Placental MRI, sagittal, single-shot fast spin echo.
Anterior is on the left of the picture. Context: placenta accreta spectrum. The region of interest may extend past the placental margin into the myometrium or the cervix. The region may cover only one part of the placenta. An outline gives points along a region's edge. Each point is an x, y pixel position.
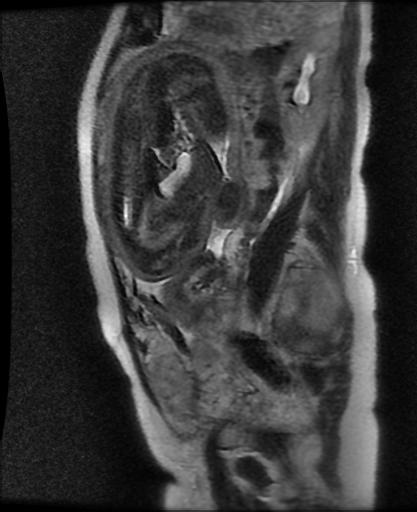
From top to bottom the placenta accreta region of interest covers roughly 40% of the picture.
Placenta accreta region of interest: outline (233, 246) (246, 253) (232, 341) (250, 374) (252, 389) (261, 393) (260, 414) (256, 419) (226, 419) (197, 437) (183, 438) (146, 390) (142, 374) (144, 329) (164, 340) (185, 369) (193, 367) (197, 322) (223, 289) (227, 252).